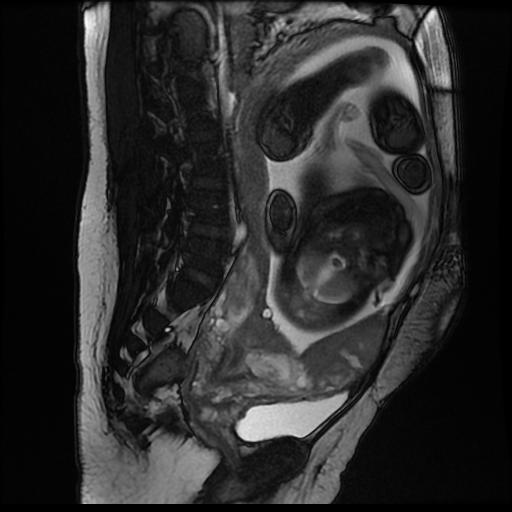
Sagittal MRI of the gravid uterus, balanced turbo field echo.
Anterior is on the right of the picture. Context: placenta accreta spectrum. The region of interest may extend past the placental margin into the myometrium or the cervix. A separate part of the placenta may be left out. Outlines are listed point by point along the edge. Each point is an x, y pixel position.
Region of interest for placenta accreta: outline 269,73 246,91 236,114 234,162 247,224 246,241 204,318 184,372 190,407 210,419 271,401 322,398 353,382 376,351 389,319 379,310 305,352 288,343 274,321 265,301 266,168 256,132 272,82.
- At its thickest the region measures about 30% of its long extent.
- From top to bottom the region covers roughly 70% of the picture.